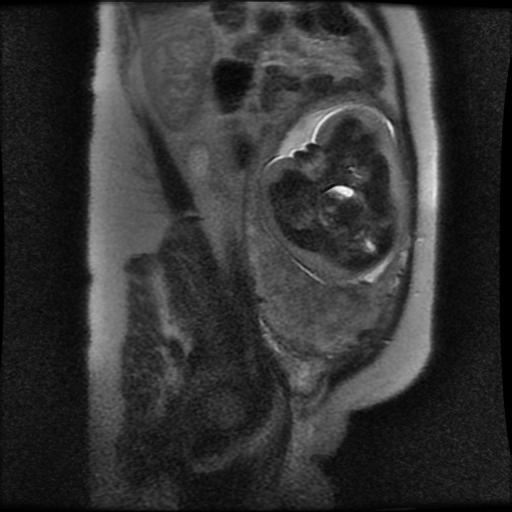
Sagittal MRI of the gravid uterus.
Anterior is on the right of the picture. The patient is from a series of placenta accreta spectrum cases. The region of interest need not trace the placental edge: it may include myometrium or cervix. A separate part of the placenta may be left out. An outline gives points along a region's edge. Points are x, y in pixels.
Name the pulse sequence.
Single-shot TSE.
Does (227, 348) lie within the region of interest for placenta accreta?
No.
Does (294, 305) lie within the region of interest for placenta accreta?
Yes, it lies within the region.
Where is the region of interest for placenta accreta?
Region of interest for placenta accreta: outline (245, 186) (246, 255) (266, 327) (288, 347) (313, 358) (351, 355) (375, 334) (392, 307) (403, 271) (404, 243) (374, 284) (323, 283) (307, 276) (264, 234).